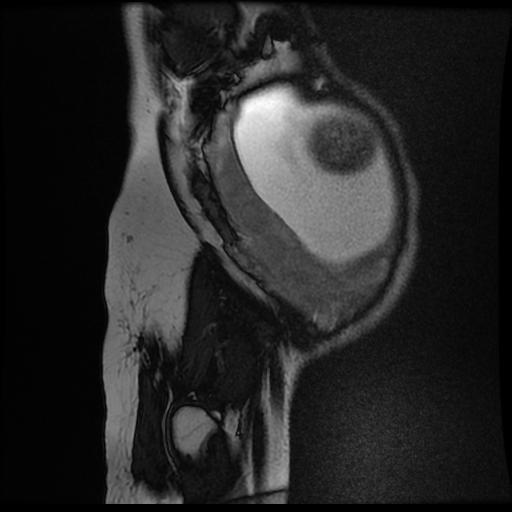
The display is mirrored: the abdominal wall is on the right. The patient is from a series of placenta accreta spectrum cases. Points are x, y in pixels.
Placental MRI, sagittal, balanced turbo field echo.
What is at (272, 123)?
Amniotic fluid.
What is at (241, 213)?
Placenta.
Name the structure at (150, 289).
Subcutaneous fat.
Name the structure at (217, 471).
Hip or thigh muscle.